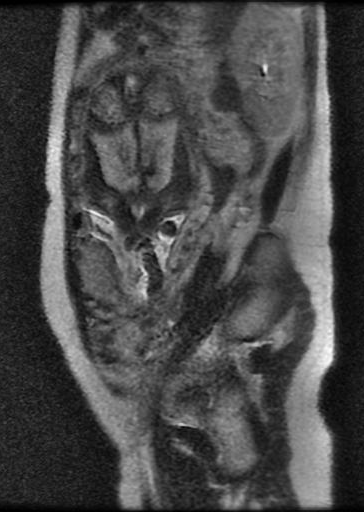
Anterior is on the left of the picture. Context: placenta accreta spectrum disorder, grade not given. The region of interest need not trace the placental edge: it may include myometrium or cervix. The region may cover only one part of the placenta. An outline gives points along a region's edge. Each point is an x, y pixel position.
Sagittal MRI of a pregnant patient.
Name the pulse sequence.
Single-shot turbo spin echo (ssh-TSE).
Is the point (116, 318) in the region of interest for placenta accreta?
Yes, it lies within the region.
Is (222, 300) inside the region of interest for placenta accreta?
No, it is outside.
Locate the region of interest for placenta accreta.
Region of interest for placenta accreta: outline (208, 223) (206, 245) (185, 276) (152, 356) (149, 359) (102, 356) (93, 341) (86, 314) (75, 239) (98, 243) (115, 261) (124, 294) (146, 307) (190, 259).